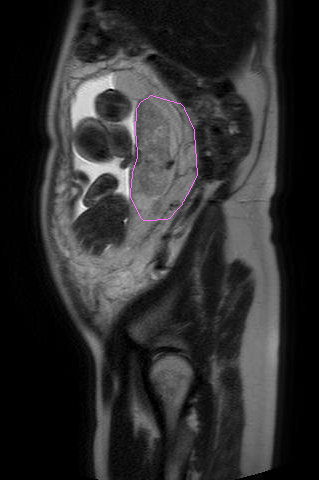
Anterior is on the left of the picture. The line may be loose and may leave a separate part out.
MRI of the pelvis in pregnancy, sagittal plane, single-shot turbo spin echo, with an outline drawn in.
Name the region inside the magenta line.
The region of interest for placenta accreta. It is at most about 50% as thick as it is long.